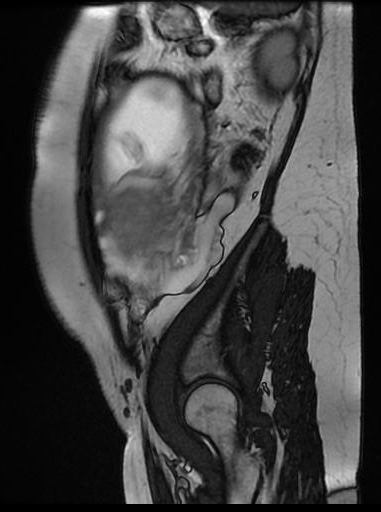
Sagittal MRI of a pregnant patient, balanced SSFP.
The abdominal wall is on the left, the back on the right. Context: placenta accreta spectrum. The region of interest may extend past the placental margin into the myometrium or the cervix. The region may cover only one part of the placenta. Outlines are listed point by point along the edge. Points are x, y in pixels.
- The placenta accreta region of interest spans about 25% of the picture's height.
- It fills about 5% of the picture.
Position of the placenta accreta region of interest: outline 202,149 198,201 184,258 155,284 141,286 115,277 106,267 99,241 97,219 102,198 130,174 177,173.